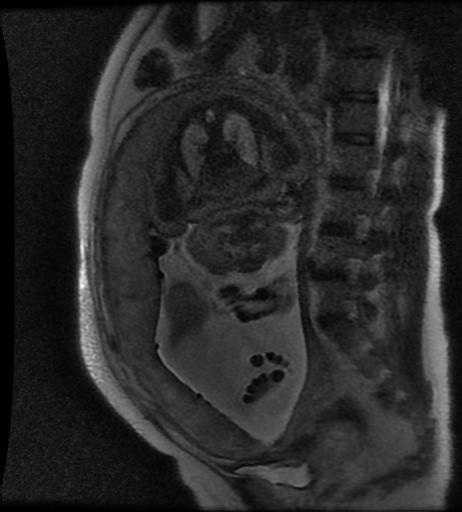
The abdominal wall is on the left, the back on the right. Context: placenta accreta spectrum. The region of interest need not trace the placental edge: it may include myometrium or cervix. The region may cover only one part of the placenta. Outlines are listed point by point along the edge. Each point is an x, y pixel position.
Sagittal MRI of the gravid uterus.
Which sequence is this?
Single-shot TSE.
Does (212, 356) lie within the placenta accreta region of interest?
No, it is outside.
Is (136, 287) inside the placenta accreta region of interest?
Yes, it lies within the region.
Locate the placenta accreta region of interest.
Placenta accreta region of interest: outline 141,117 149,238 159,270 153,347 189,389 277,455 225,457 189,440 148,392 112,326 98,264 103,205 118,151.